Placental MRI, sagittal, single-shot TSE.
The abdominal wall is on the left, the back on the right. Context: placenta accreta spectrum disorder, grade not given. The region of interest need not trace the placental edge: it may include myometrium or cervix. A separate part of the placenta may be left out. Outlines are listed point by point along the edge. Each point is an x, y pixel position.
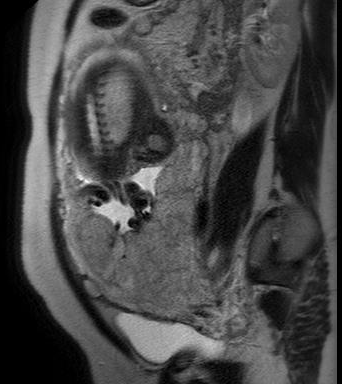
- The placental region of interest spans about 70% of the picture's height.
- It fills about 13% of the picture.
Placental region of interest: outline 150,52 171,60 186,98 201,118 207,146 205,177 187,209 187,241 210,287 207,304 194,324 127,312 101,295 92,296 74,271 63,241 59,179 67,168 89,213 106,218 114,233 136,233 153,209 159,172 186,139 162,96.